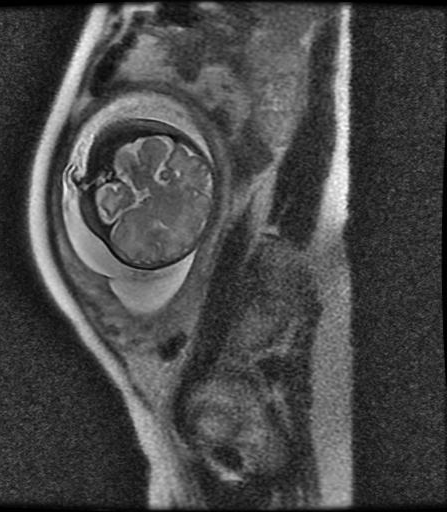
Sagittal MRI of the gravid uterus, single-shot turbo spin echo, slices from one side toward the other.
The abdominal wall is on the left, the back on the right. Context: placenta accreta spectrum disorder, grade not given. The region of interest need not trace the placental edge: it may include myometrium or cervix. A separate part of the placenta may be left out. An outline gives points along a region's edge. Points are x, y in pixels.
Image 1: placenta accreta region of interest, outline 203,244 203,279 192,331 187,333 188,328 182,325 150,350 116,350 77,300 73,266 105,276 129,313 148,318 170,306.
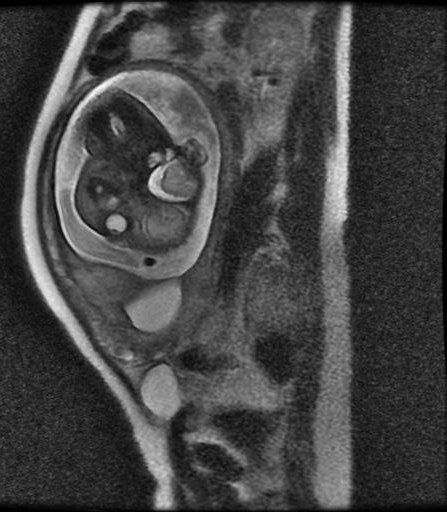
Image 2: region of interest, outline 58,223 78,258 157,280 121,302 133,326 150,334 169,328 179,315 181,280 216,234 212,301 195,334 180,349 147,360 126,361 100,345 54,268.
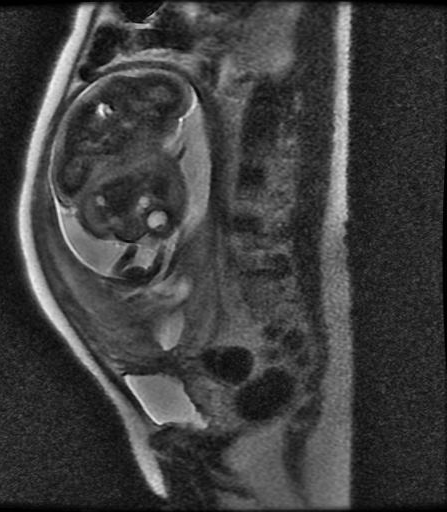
Image 3: region of interest, outline 46,179 57,226 72,255 84,267 116,293 170,298 150,328 164,349 178,348 187,301 194,288 193,277 182,273 176,262 207,213 217,315 202,352 186,371 126,367 105,352 72,314 38,247 35,212.
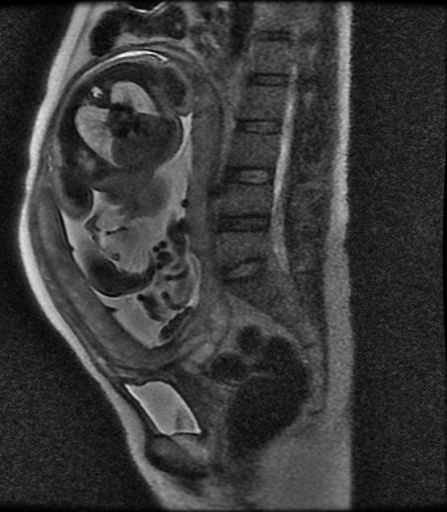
Image 4: region of interest, outline 194,79 209,82 221,110 207,218 218,279 228,303 228,323 220,345 202,372 223,385 223,395 213,415 201,414 173,378 159,373 148,373 140,378 124,374 97,352 48,285 36,253 32,229 33,201 47,188 60,217 67,247 90,290 107,313 145,351 167,347 195,313 202,282 202,264 191,245 185,224 194,177.
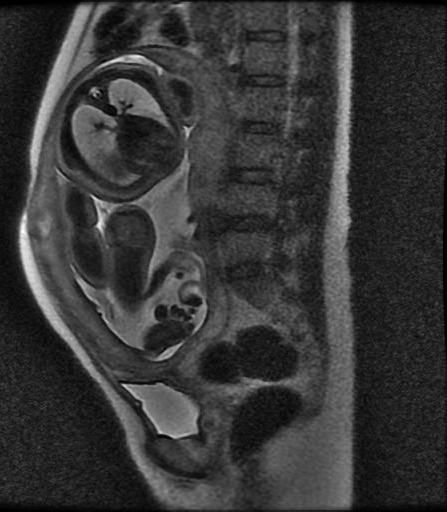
Image 5: region of interest, outline 148,47 172,50 195,59 211,73 224,96 231,137 219,186 209,208 208,231 226,304 220,332 196,359 162,374 128,379 91,353 47,272 35,227 36,177 47,132 51,147 56,233 76,289 113,333 134,351 153,362 172,357 207,319 208,268 193,199 190,162 190,142 203,109 191,82 142,53.
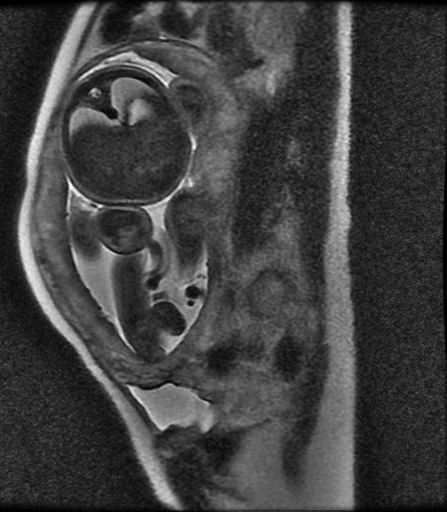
Image 6: region of interest, outline 174,43 208,56 233,83 243,111 242,161 224,292 185,363 162,383 141,388 126,380 90,345 73,319 51,278 34,210 52,132 64,181 70,253 90,298 123,347 139,361 159,362 180,345 209,293 208,208 195,165 213,129 216,105 206,83 139,52.
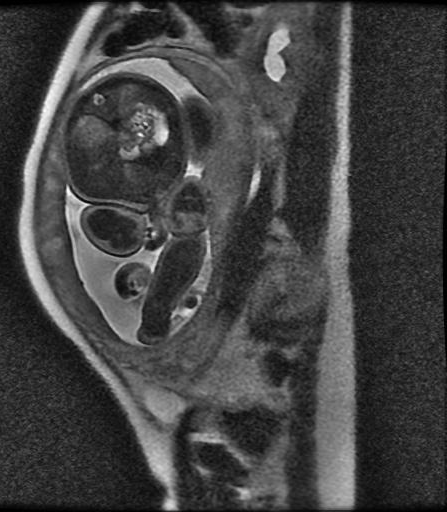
Image 7: region of interest, outline 173,45 207,55 230,78 245,111 255,157 222,277 210,353 201,368 184,375 152,372 125,362 93,336 48,280 39,253 37,217 41,163 50,134 63,182 75,269 107,327 131,346 160,346 177,339 190,324 212,281 211,208 204,172 226,133 226,122 219,106 183,74.
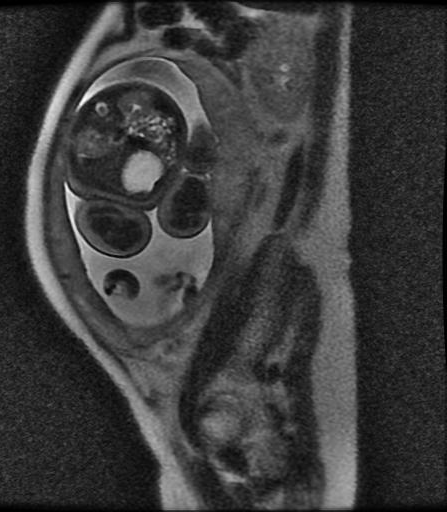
Image 8: region of interest, outline 172,51 208,61 235,87 251,125 251,176 241,217 206,309 188,345 184,350 162,357 136,356 117,349 97,332 50,253 51,164 59,148 64,173 64,207 74,243 96,294 117,317 132,325 165,326 196,297 214,261 213,174 217,168 220,141 195,84 174,61.